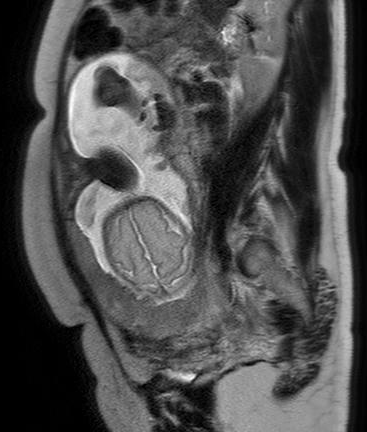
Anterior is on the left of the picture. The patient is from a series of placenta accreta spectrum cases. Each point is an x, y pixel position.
Sagittal MRI of a pregnant patient, single-shot turbo spin echo.
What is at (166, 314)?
Placenta.
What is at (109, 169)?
Fetal limb.
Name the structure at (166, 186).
Amniotic fluid.
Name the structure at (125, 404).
Subcutaneous fat.
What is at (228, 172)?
Iliopsoas muscle.